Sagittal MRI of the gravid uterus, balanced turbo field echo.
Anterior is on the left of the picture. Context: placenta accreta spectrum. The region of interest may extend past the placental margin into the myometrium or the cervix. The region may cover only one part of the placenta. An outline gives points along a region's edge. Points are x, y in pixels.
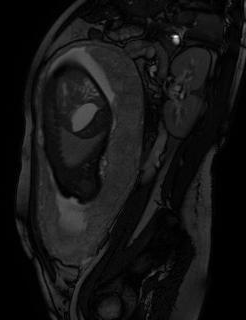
The region of interest for placenta accreta takes up about 11% of the picture's area.
Position of the region of interest for placenta accreta: outline 97,43 118,45 136,68 143,88 142,143 132,189 93,259 88,265 79,266 63,262 44,248 36,212 39,149 54,197 55,227 58,235 61,238 73,238 88,227 90,209 105,180 108,149 116,128 115,89 104,64 85,50 88,45.